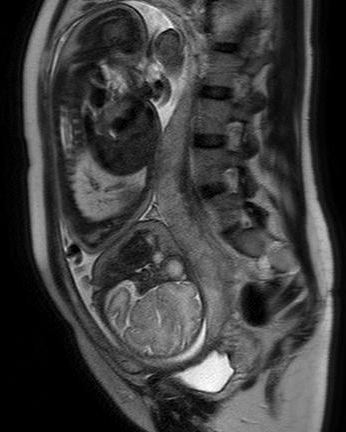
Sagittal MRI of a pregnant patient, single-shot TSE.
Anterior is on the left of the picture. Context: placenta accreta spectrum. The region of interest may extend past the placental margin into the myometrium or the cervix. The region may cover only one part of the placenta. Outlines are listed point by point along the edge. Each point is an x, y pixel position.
The placenta accreta region of interest fills about 5% of the picture. From top to bottom the region covers roughly 60% of the picture.
Position of the placenta accreta region of interest: outline 190,94 182,152 184,193 205,228 233,262 231,320 211,348 207,347 208,308 202,286 186,249 164,219 159,203 159,142 177,105.